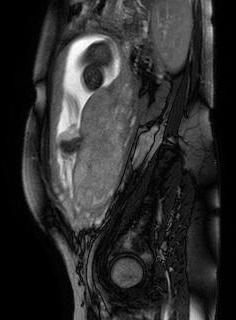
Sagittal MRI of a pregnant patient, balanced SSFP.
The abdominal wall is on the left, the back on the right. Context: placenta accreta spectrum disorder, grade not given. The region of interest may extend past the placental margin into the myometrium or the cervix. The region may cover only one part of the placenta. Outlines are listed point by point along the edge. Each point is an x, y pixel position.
Measurements: The placenta accreta region of interest fills about 9% of the picture. It is at most about 35% as thick as it is long.
Position of the placenta accreta region of interest: outline (123, 75) (136, 81) (136, 134) (106, 217) (78, 232) (56, 199) (68, 195) (75, 200) (74, 167) (82, 157) (81, 111) (97, 90) (111, 87).